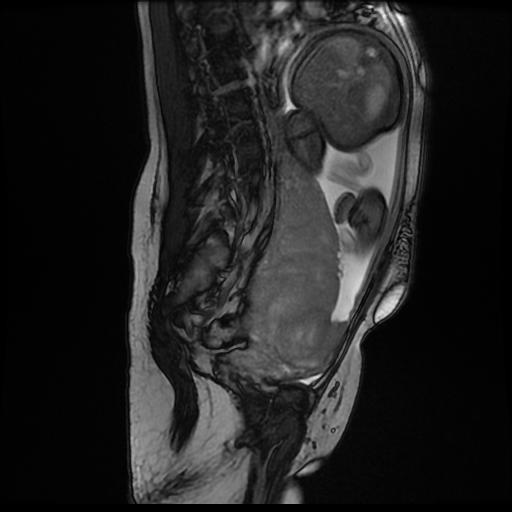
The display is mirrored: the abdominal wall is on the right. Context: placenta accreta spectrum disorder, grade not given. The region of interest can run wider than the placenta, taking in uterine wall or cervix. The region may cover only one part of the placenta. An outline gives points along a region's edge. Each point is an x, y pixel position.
Sagittal MRI of the gravid uterus, balanced turbo field echo.
The region of interest for placenta accreta fills about 6% of the picture.
Region of interest for placenta accreta: outline 283,155 276,162 274,228 254,273 251,338 276,366 314,373 334,360 348,329 329,322 339,292 337,239 322,191.